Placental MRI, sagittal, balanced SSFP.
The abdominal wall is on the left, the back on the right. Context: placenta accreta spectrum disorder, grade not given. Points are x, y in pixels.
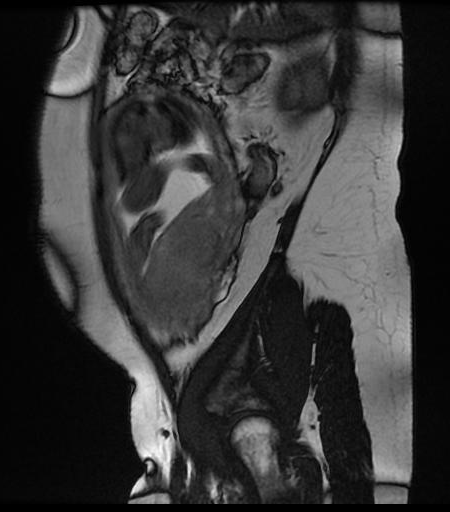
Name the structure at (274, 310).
Iliopsoas muscle.
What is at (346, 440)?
Gluteal muscle.
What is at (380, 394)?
Subcutaneous fat.
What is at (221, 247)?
Placenta.
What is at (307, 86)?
Maternal kidney.